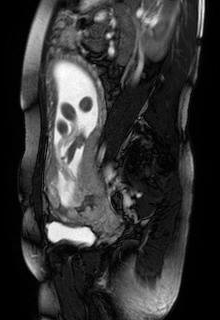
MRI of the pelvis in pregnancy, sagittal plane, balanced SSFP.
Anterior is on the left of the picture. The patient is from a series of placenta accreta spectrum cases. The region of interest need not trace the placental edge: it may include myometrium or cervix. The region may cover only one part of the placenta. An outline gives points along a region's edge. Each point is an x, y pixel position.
- From top to bottom the placenta accreta region of interest covers roughly 35% of the picture.
Position of the placenta accreta region of interest: outline (97, 128) (100, 130) (95, 154) (96, 167) (104, 179) (106, 199) (117, 219) (119, 229) (106, 237) (97, 236) (90, 226) (70, 225) (51, 217) (43, 191) (44, 162) (47, 151) (51, 146) (56, 164) (56, 191) (59, 203) (63, 207) (74, 203) (76, 198) (74, 195) (76, 173) (83, 157) (86, 140).